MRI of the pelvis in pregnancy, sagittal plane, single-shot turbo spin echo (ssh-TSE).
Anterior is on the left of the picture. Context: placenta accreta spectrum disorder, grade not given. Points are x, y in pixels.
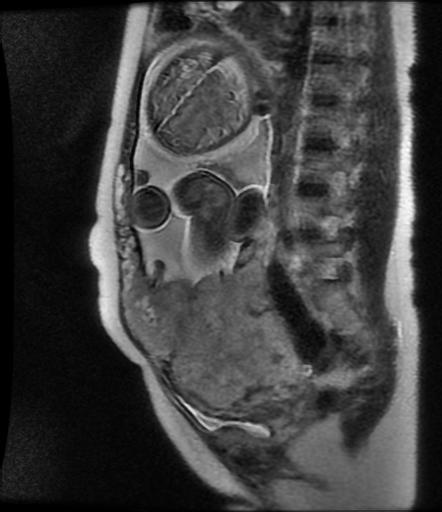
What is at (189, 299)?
Placenta.
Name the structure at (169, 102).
Fetal brain.
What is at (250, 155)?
Amniotic fluid.
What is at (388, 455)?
Subcutaneous fat.